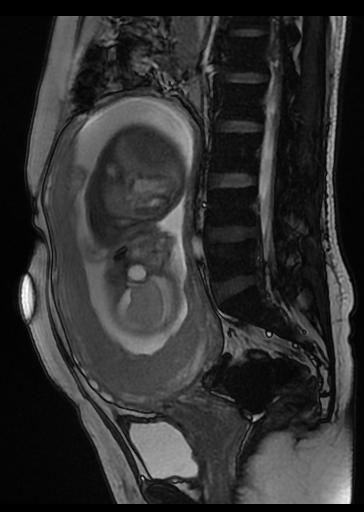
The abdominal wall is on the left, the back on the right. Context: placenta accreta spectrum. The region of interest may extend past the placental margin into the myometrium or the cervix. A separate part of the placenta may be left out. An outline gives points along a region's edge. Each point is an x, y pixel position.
Sagittal MRI of a pregnant patient, balanced SSFP.
{"placenta accreta region of interest": "outline 75,135 71,200 91,304 116,343 143,356 157,354 187,317 185,288 194,263 223,339 196,384 238,416 222,443 203,441 157,411 103,399 72,354 53,295 52,248 40,196 57,154"}
The region spans about 60% of the picture's height. It fills about 10% of the picture.